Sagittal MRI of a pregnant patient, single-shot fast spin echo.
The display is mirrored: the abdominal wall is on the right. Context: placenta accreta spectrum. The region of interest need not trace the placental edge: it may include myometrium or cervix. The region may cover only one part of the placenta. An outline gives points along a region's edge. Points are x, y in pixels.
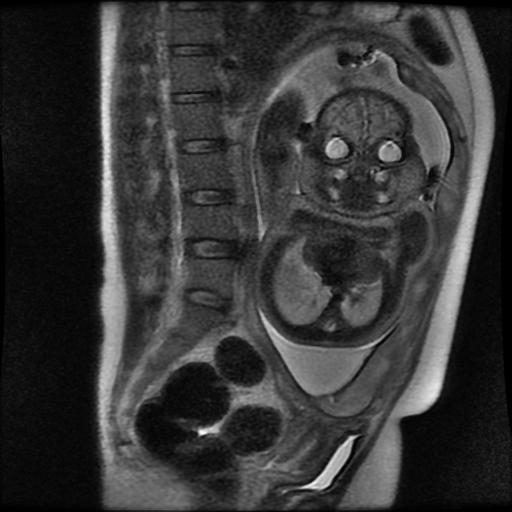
- At its thickest the region of interest for placenta accreta measures about 10% of its long extent.
Position of the region of interest for placenta accreta: outline 409,50 398,56 400,76 436,104 450,132 451,157 438,209 438,251 430,267 415,283 397,331 381,344 344,388 303,406 282,444 266,459 263,468 303,483 328,462 345,438 366,427 405,365 461,204 466,137 448,94 434,74.